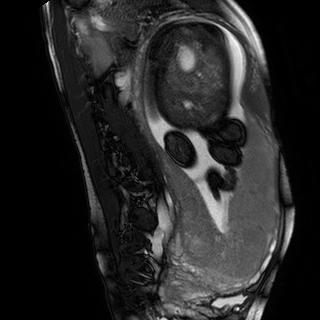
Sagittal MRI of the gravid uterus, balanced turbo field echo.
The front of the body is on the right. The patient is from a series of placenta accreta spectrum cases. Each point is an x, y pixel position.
Maternal bowel: (117, 26) and (125, 79).
Maternal kidney: (91, 49).
Fetal limb: (225, 136).
Placenta: (233, 245).